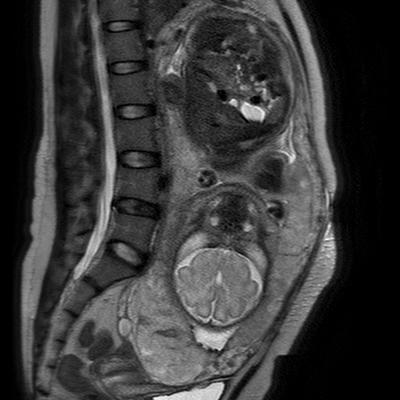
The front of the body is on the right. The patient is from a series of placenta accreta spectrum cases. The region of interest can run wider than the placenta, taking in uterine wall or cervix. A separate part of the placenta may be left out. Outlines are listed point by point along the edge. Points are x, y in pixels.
Sagittal MRI of a pregnant patient, single-shot turbo spin echo (ssh-TSE).
- From top to bottom the region of interest for placenta accreta covers roughly 70% of the picture.
- It fills about 12% of the picture.
Region of interest for placenta accreta: outline 170,109 163,113 165,207 151,262 127,284 119,302 119,332 127,340 93,364 100,387 115,397 134,398 238,369 308,262 321,220 324,197 315,171 302,157 294,160 287,180 289,210 265,292 227,350 205,352 179,316 166,275 195,178 195,150.